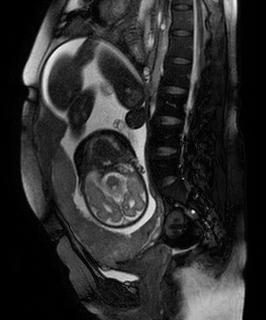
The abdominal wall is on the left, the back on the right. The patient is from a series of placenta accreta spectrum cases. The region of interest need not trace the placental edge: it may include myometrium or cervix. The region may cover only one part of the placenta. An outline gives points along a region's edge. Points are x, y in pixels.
MRI of the pelvis in pregnancy, sagittal plane, balanced SSFP.
Placenta accreta region of interest: outline 58,147 73,168 75,207 92,224 112,234 128,236 142,228 157,210 160,232 154,241 168,245 172,251 160,273 152,278 112,268 91,256 78,243 58,211 49,177 45,173 50,157.
The region fills about 6% of the picture.